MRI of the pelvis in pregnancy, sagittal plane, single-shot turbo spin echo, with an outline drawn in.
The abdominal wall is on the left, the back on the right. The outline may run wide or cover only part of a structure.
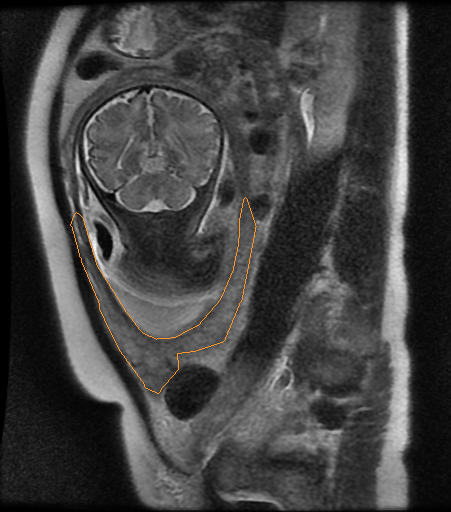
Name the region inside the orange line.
The region of interest for placenta accreta. It takes up about 3% of the picture's area.